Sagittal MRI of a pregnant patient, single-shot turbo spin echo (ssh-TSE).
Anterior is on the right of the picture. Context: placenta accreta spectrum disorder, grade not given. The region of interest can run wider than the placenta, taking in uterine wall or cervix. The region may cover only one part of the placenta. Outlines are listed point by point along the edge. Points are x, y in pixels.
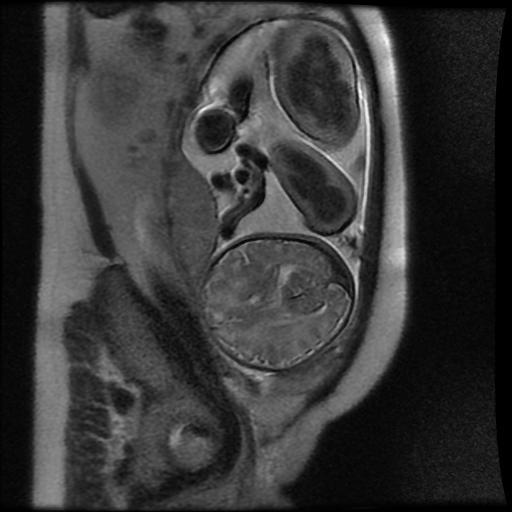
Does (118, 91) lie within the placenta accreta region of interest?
No, it is outside.
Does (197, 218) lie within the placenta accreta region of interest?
Yes, it lies within the region.
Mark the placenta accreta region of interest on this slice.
Placenta accreta region of interest: outline (189, 161) (177, 168) (171, 204) (175, 257) (210, 357) (226, 379) (261, 398) (307, 389) (318, 382) (334, 363) (343, 342) (258, 385) (246, 373) (229, 365) (212, 342) (199, 307) (196, 281) (214, 243) (214, 211) (206, 183).